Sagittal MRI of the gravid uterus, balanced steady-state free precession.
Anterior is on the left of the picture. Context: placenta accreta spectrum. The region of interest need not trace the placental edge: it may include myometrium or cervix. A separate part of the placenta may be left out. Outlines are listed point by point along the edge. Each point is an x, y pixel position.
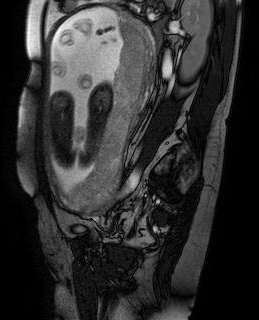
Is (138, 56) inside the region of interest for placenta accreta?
Yes.
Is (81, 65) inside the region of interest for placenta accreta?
No, it is outside.
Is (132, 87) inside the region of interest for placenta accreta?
Yes.
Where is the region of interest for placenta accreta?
Region of interest for placenta accreta: outline 125,14 136,17 147,25 153,38 154,79 145,110 125,153 122,179 114,202 105,215 94,216 66,209 59,202 63,197 69,196 73,188 86,181 97,164 115,101 115,81 125,46 122,28 122,16.